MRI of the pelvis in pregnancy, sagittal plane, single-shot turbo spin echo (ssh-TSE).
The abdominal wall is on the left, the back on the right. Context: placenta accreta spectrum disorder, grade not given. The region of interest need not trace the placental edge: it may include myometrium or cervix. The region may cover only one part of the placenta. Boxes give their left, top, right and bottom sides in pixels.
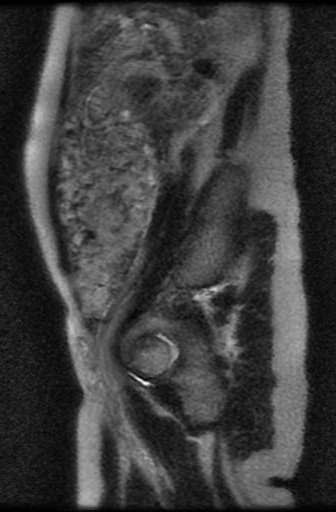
Position of the placenta accreta region of interest: box left=55, top=157, right=149, bottom=313.
The region takes up about 6% of the picture's area. It is at most about 55% as thick as it is long.